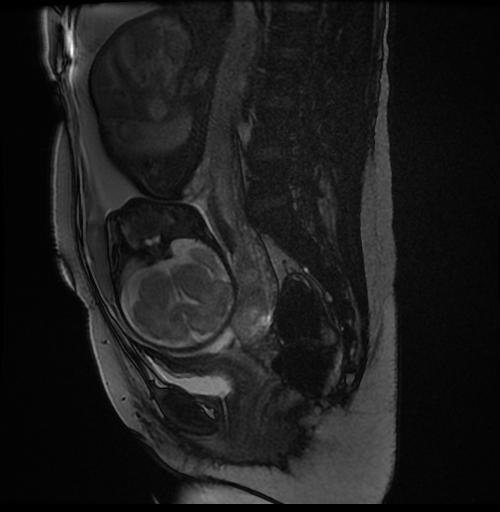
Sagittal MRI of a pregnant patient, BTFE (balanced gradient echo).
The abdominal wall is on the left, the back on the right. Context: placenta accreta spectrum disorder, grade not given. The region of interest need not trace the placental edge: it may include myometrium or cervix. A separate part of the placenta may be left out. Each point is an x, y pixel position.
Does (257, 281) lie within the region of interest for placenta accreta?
Yes.
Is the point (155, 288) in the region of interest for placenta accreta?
No.
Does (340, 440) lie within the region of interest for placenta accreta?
No, it lies outside the region.